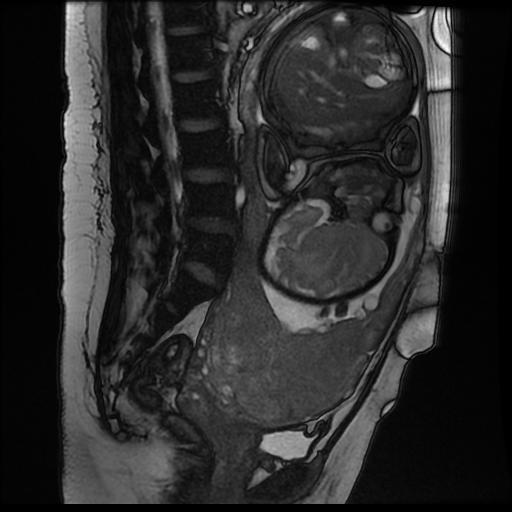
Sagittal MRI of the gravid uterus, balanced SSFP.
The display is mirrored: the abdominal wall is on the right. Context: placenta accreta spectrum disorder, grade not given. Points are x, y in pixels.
{"maternal vertebral body": "(186, 53), (197, 100) and (206, 200)", "fetal trunk": "(306, 78)", "fetal brain": "(297, 273)", "placenta": "(295, 378)", "subcutaneous fat": "(137, 468)"}